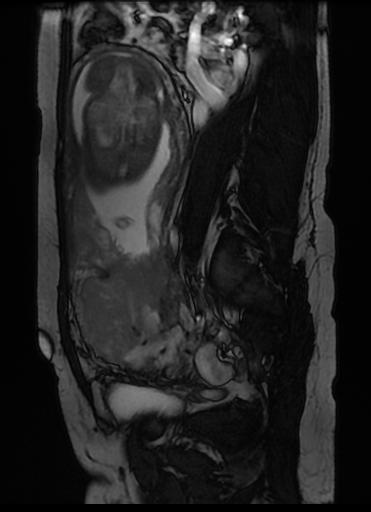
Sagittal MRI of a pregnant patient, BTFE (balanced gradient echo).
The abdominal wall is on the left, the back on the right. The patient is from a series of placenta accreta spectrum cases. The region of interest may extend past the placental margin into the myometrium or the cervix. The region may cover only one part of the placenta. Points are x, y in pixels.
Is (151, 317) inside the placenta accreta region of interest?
Yes.
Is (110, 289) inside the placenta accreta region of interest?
Yes, it is inside.
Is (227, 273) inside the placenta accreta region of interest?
No, it is outside.